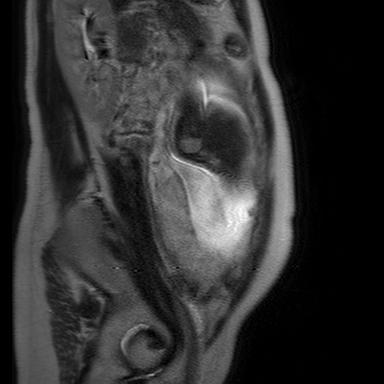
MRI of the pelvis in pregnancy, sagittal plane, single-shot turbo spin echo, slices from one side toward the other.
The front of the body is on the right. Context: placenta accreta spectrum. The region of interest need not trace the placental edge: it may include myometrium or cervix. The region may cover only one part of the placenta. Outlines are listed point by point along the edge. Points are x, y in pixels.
Image 1: region of interest for placenta accreta, outline (156, 141) (150, 151) (148, 174) (164, 240) (180, 273) (202, 299) (224, 281) (228, 263) (225, 258) (204, 249) (195, 237) (183, 186).
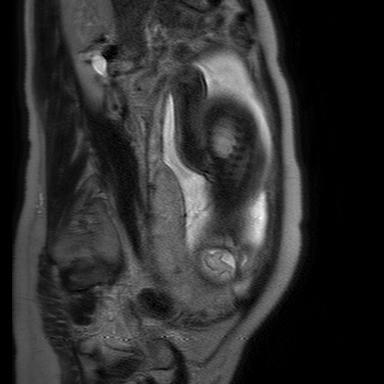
Image 2: region of interest, outline (148, 153) (151, 247) (161, 287) (189, 320) (211, 320) (229, 311) (234, 295) (231, 291) (205, 288) (193, 276) (183, 245) (183, 206) (178, 182) (163, 161).
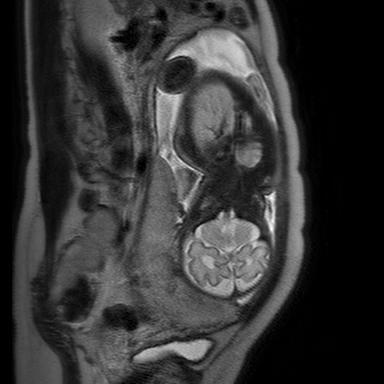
Image 3: region of interest, outline (159, 157) (149, 159) (140, 228) (128, 268) (133, 296) (147, 318) (167, 328) (214, 327) (234, 320) (240, 307) (190, 290) (178, 274) (173, 176).
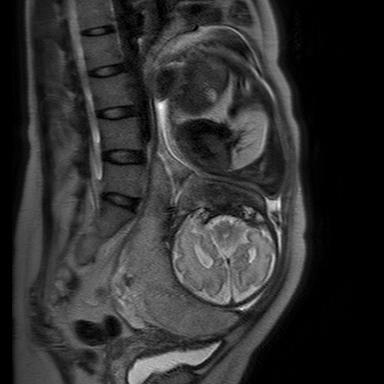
Image 4: region of interest, outline (159, 161) (153, 165) (144, 208) (120, 251) (111, 287) (113, 304) (141, 332) (110, 343) (110, 356) (125, 363) (141, 355) (219, 340) (244, 317) (191, 301) (177, 287) (167, 266) (169, 191).
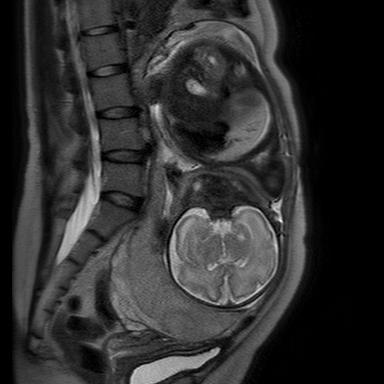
Image 5: region of interest, outline (154, 158) (150, 203) (122, 236) (112, 259) (109, 298) (126, 329) (114, 333) (104, 347) (115, 361) (136, 362) (176, 348) (194, 350) (214, 343) (236, 332) (257, 308) (235, 314) (207, 309) (174, 287) (160, 255) (165, 192).
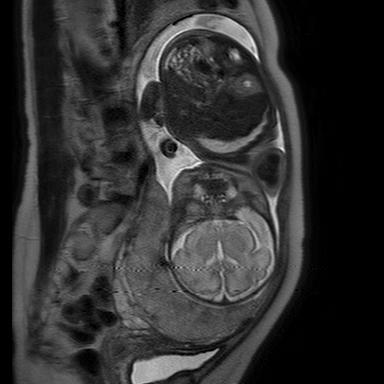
Image 6: region of interest, outline (151, 176) (113, 270) (121, 323) (111, 328) (102, 356) (112, 372) (154, 352) (228, 340) (249, 325) (255, 310) (255, 303) (240, 308) (202, 307) (175, 289) (161, 254) (166, 194).
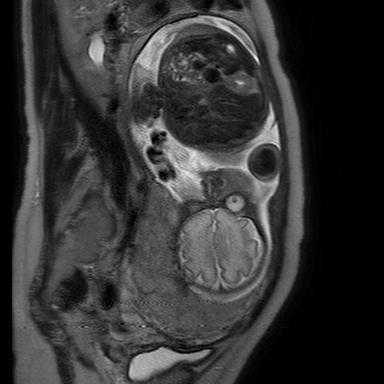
Image 7: region of interest, outline (155, 184) (145, 185) (124, 257) (124, 310) (136, 325) (159, 340) (176, 345) (215, 342) (238, 329) (259, 294) (261, 281) (251, 295) (225, 304) (208, 303) (191, 293) (170, 262) (170, 241) (179, 205) (162, 186).
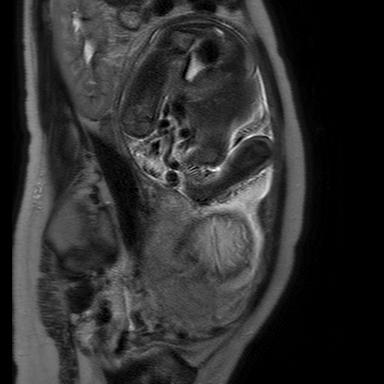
Image 8: region of interest, outline (168, 192) (156, 193) (132, 279) (145, 313) (161, 328) (214, 331) (236, 317) (250, 298) (253, 283) (218, 290) (200, 283) (178, 264) (174, 245) (187, 224) (187, 211).
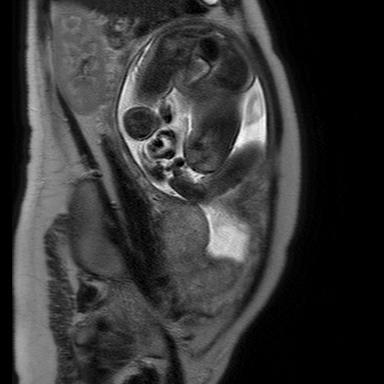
Image 9: region of interest, outline (180, 199) (162, 202) (153, 230) (160, 273) (169, 312) (200, 318) (227, 304) (254, 271) (210, 257) (204, 248) (208, 239) (204, 217) (192, 202).